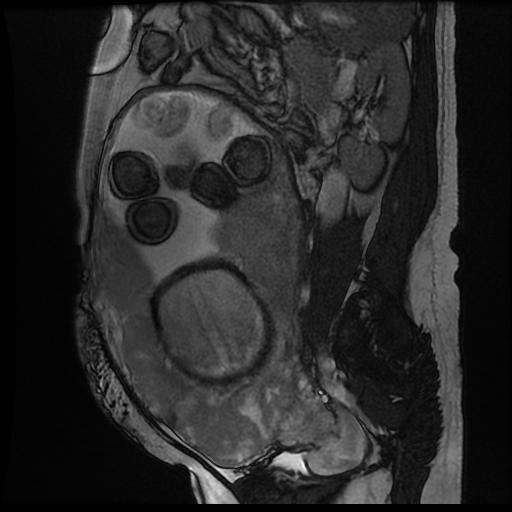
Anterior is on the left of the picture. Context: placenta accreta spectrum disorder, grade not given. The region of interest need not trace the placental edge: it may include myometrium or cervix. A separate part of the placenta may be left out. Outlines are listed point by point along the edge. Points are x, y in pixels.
Sagittal MRI of a pregnant patient, balanced turbo field echo.
Position of the placenta accreta region of interest: outline (283, 146) (303, 226) (299, 349) (336, 438) (314, 449) (273, 445) (254, 461) (225, 467) (155, 418) (125, 376) (94, 301) (93, 222) (99, 202) (147, 268) (153, 332) (169, 367) (196, 383) (245, 381) (275, 351) (275, 315) (242, 266) (213, 240) (221, 216) (269, 175).
The region spans about 65% of the picture's height. It fills about 12% of the picture.